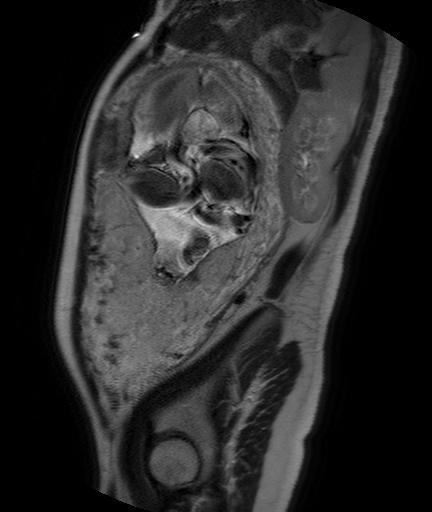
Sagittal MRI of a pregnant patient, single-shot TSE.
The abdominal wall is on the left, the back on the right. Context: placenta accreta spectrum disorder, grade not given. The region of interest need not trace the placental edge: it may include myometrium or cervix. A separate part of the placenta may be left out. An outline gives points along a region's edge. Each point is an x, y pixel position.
Position of the placental region of interest: outline (100, 174) (138, 206) (154, 272) (167, 281) (183, 280) (214, 251) (245, 235) (214, 331) (189, 361) (132, 397) (104, 389) (81, 332) (92, 194).
At its thickest the region measures about 50% of its long extent.